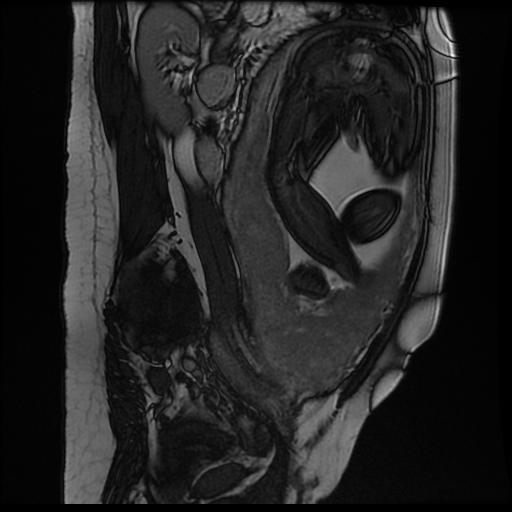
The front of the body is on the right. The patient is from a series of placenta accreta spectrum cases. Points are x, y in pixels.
Placental MRI, sagittal, balanced steady-state free precession.
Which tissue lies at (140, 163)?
Paraspinal muscle.
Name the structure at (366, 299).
Placenta.
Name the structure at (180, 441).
Hip bone.
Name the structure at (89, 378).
Subcutaneous fat.
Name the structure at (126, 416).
Gluteal muscle.